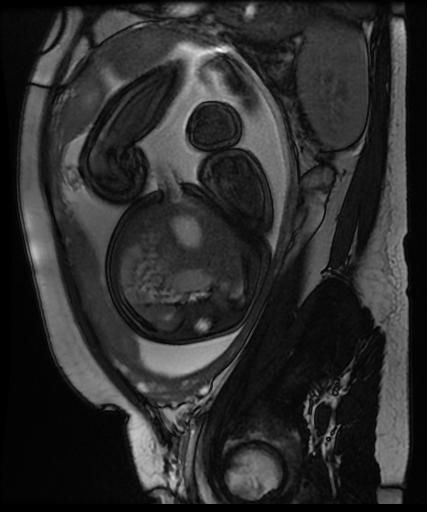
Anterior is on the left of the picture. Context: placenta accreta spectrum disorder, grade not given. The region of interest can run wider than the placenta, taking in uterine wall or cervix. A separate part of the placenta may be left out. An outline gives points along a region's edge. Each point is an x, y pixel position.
Placental MRI, sagittal, balanced SSFP.
From top to bottom the placenta accreta region of interest covers roughly 75% of the picture. At its thickest the region measures about 10% of its long extent.
Position of the placenta accreta region of interest: outline (156, 21) (180, 35) (174, 46) (150, 67) (124, 79) (111, 60) (104, 64) (97, 113) (62, 150) (59, 185) (95, 260) (105, 295) (136, 339) (148, 370) (164, 378) (180, 378) (208, 369) (207, 393) (174, 407) (138, 395) (114, 370) (98, 344) (66, 265) (51, 208) (49, 179) (52, 116) (62, 90) (106, 39) (122, 29).